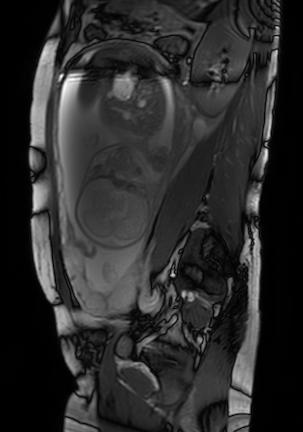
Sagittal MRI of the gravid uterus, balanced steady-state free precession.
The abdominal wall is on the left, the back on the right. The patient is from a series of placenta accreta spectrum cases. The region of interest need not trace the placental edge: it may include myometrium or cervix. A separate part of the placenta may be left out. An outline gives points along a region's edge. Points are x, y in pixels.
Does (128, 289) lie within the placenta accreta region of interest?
Yes.
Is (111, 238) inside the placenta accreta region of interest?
No, it is outside.
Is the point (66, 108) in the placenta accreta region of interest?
No, it lies outside the region.
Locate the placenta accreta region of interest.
Placenta accreta region of interest: outline 67,222 77,241 85,282 96,293 112,290 144,251 140,293 132,311 122,316 107,318 95,315 82,307 65,275 60,249.